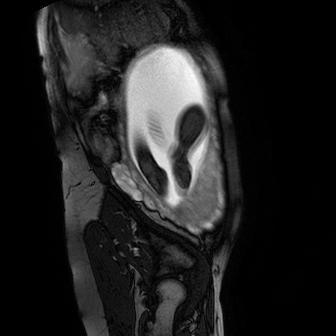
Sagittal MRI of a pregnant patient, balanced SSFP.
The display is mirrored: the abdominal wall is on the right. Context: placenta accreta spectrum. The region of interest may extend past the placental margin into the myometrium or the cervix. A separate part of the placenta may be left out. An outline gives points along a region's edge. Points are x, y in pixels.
Position of the placenta accreta region of interest: outline 215,125 194,185 178,205 164,209 176,222 191,231 207,229 218,220 224,202 219,137.
The region is at most about 35% as thick as it is long. It spans about 30% of the picture's height.